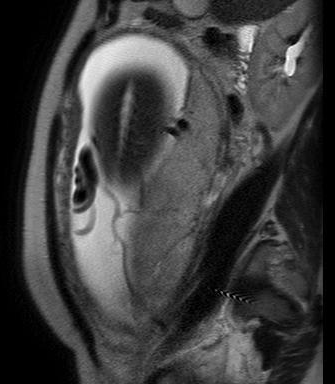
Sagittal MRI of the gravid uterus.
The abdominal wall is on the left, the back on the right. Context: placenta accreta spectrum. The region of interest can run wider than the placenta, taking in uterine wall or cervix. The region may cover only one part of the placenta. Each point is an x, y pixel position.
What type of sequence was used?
Single-shot fast spin echo.
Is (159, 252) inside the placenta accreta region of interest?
Yes.
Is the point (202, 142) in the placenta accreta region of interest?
Yes, it is inside.
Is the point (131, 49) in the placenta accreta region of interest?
No, it is outside.